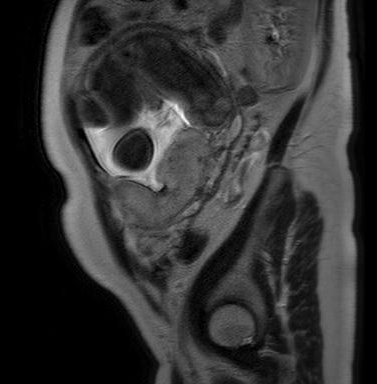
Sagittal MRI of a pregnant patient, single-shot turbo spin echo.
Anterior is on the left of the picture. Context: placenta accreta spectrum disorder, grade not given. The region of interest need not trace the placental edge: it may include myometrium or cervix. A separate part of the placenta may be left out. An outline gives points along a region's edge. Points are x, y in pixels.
Placenta accreta region of interest: outline (188, 126) (215, 137) (229, 130) (232, 144) (218, 183) (182, 236) (160, 260) (147, 263) (123, 242) (107, 201) (107, 186) (132, 180) (161, 192) (165, 187) (157, 170) (180, 129).
Measurements: At its thickest the region measures about 40% of its long extent.